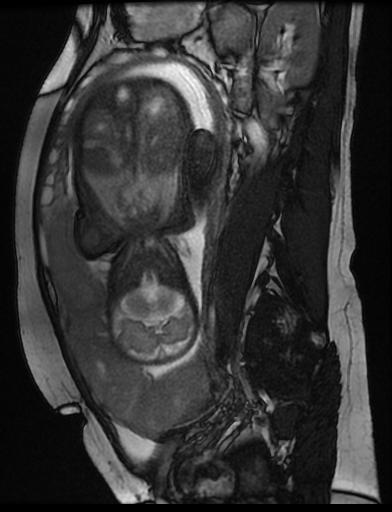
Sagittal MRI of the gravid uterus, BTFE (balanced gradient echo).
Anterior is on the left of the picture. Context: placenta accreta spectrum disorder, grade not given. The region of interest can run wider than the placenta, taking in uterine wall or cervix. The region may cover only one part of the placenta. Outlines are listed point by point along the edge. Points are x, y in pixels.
The region of interest for placenta accreta fills about 7% of the picture.
Region of interest for placenta accreta: outline (64, 197) (73, 246) (104, 290) (99, 313) (107, 343) (151, 379) (192, 360) (204, 341) (204, 410) (178, 429) (149, 437) (113, 419) (82, 377) (50, 300) (36, 231) (42, 207).